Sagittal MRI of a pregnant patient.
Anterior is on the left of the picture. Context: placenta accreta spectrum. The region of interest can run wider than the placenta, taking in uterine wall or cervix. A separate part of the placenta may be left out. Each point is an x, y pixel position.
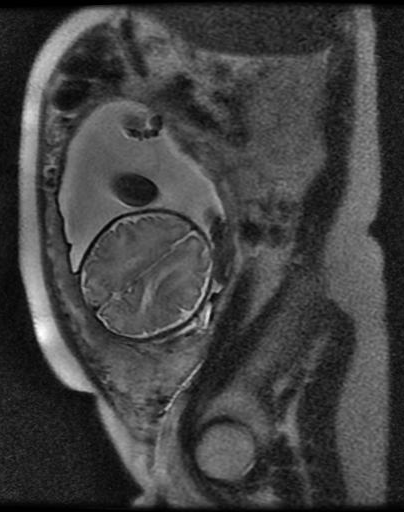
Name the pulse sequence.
Single-shot turbo spin echo (ssh-TSE).
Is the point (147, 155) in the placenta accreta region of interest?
No, it is outside.
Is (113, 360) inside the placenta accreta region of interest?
Yes, it is inside.
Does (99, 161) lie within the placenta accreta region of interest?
No.